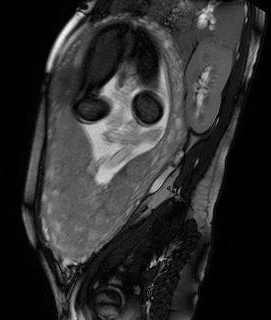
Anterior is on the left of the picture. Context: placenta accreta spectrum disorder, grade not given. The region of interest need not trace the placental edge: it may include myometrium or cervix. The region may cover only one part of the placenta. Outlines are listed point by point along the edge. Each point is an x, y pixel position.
MRI of the pelvis in pregnancy, sagittal plane, balanced turbo field echo.
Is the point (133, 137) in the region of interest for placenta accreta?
No, it lies outside the region.
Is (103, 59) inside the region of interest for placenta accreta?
No.
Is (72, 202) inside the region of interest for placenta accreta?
Yes, it is inside.
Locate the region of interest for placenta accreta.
Region of interest for placenta accreta: outline (64, 106) (87, 137) (86, 171) (98, 185) (106, 187) (111, 178) (150, 152) (148, 188) (134, 215) (117, 237) (85, 263) (57, 264) (39, 220) (45, 191) (45, 141).